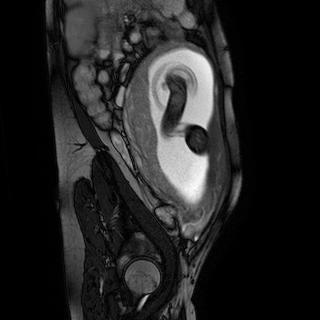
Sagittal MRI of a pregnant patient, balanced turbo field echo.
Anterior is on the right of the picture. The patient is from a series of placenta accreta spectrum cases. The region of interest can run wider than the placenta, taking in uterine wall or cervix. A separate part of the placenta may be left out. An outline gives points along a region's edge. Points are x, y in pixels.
- The region of interest for placenta accreta fills about 4% of the picture.
Region of interest for placenta accreta: outline 183,40 168,40 150,50 135,70 125,93 123,108 123,121 140,173 153,193 168,204 178,207 181,203 163,178 154,152 156,137 148,111 146,76 147,64 154,55 165,50 187,47 202,53 197,46.